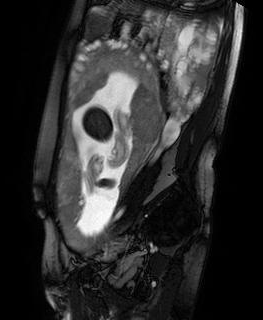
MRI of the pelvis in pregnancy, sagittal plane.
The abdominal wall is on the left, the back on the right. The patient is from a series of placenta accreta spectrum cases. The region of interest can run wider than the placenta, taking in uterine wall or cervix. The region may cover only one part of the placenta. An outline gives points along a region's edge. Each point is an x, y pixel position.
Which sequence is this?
Balanced turbo field echo.
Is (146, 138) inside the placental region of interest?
Yes, it lies within the region.
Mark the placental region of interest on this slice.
Placental region of interest: outline 140,84 148,85 160,95 162,99 159,100 167,112 167,121 161,130 157,147 120,194 121,180 133,149 130,100.